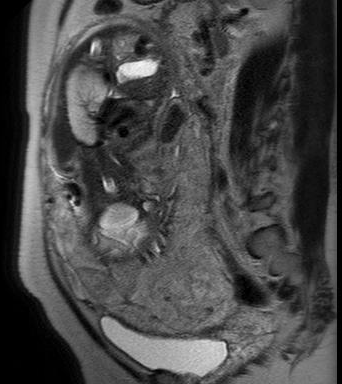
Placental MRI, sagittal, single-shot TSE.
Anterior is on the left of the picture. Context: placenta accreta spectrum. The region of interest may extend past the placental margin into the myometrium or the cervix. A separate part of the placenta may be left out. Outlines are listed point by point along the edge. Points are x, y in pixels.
The region of interest for placenta accreta spans about 60% of the picture's height.
Region of interest for placenta accreta: outline (194, 112) (205, 121) (210, 141) (211, 222) (217, 250) (238, 304) (266, 309) (270, 329) (261, 342) (158, 336) (126, 326) (71, 291) (54, 253) (41, 146) (89, 255) (102, 266) (132, 270) (153, 261) (167, 245) (178, 149).